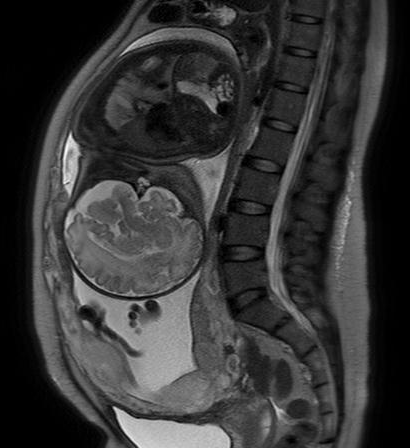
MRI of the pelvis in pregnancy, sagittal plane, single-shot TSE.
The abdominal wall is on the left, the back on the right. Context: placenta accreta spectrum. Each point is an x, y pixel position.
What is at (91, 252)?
Fetal brain.
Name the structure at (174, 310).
Amniotic fluid.
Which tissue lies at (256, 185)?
Maternal vertebral body.
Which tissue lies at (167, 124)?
Fetal trunk.